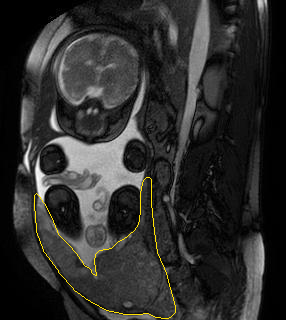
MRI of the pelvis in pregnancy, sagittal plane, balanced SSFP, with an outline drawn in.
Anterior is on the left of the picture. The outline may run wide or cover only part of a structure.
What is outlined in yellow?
The placenta accreta region of interest. From top to bottom the region covers roughly 45% of the picture. It fills about 8% of the picture.